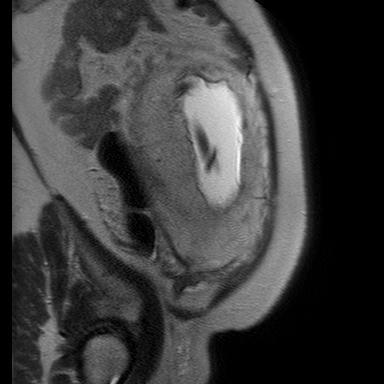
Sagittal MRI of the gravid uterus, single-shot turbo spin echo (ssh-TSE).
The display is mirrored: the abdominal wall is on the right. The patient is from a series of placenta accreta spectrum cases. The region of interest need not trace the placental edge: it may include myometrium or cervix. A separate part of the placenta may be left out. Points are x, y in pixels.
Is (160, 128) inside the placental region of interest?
Yes, it lies within the region.
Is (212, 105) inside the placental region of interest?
No.
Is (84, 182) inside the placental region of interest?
No, it is outside.